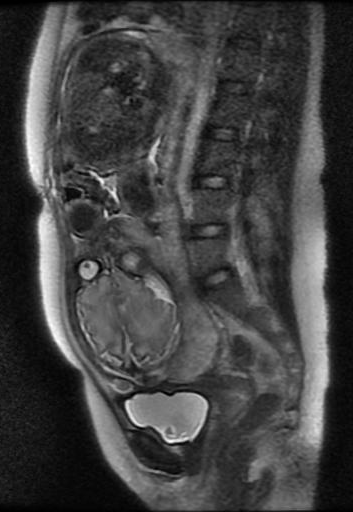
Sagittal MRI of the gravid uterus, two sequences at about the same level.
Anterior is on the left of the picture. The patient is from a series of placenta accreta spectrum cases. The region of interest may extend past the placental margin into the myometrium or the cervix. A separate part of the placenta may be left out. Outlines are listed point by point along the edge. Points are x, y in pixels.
Image 1, single-shot TSE: region of interest for placenta accreta, outline 154,30 189,43 197,59 194,96 175,163 174,188 180,208 184,253 194,289 215,312 226,332 225,353 218,370 231,369 250,376 253,398 241,413 229,418 207,392 194,387 163,387 182,344 183,308 158,239 157,156 172,117 174,90 169,66 147,35.
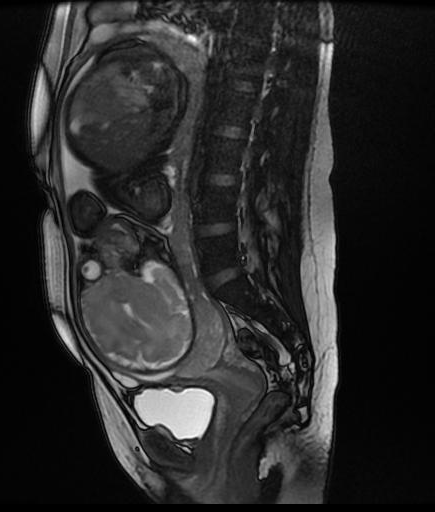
Image 2, balanced SSFP: region of interest, outline 151,32 178,38 209,60 188,178 193,248 203,285 223,306 238,349 258,365 267,380 256,404 242,406 212,385 171,378 192,352 198,334 197,315 173,244 172,196 176,170 168,160 186,114 189,85 185,73 167,51 140,34.